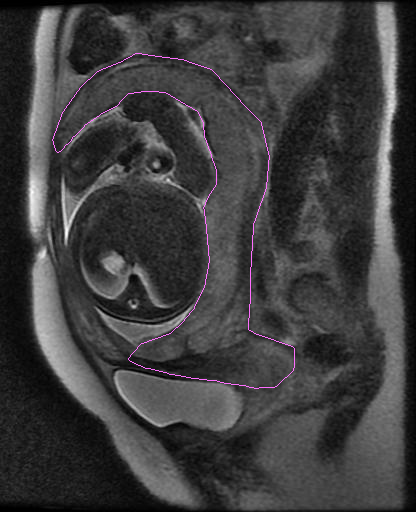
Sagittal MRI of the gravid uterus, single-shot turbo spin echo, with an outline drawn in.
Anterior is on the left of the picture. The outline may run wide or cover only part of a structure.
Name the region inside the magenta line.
The placenta accreta region of interest. It is at most about 20% as thick as it is long.